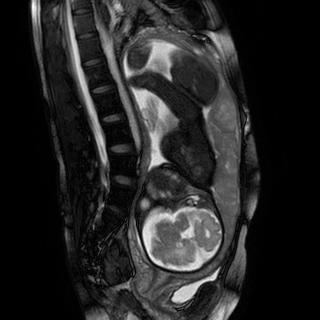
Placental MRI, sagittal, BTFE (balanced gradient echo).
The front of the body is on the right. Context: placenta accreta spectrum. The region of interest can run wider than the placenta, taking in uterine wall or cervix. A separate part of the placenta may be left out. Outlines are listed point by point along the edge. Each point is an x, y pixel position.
Placental region of interest: outline 224,76 208,121 216,145 215,196 226,230 225,243 211,264 191,274 159,272 138,262 134,284 137,296 144,300 163,300 172,290 209,275 225,252 237,217 240,145 235,96.
- The region is at most about 15% as thick as it is long.
- From top to bottom the region covers roughly 70% of the picture.